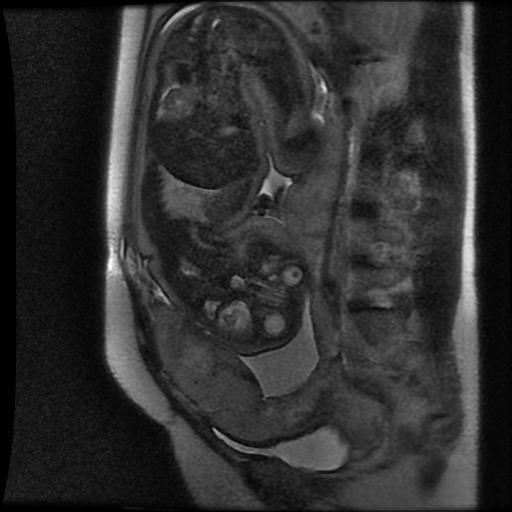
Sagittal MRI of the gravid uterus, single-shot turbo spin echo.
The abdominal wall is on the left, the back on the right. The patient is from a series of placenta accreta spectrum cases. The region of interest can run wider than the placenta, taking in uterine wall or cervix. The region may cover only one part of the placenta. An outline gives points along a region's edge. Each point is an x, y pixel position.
- From top to bottom the placental region of interest covers roughly 65% of the picture.
- It fills about 7% of the picture.
Position of the placental region of interest: outline 332,103 342,127 344,167 319,289 332,311 343,358 342,393 334,417 327,423 273,445 244,443 220,432 163,370 155,345 156,303 230,354 254,378 265,398 279,398 304,386 313,375 319,353 308,314 310,269 285,203 287,189 315,167 328,141.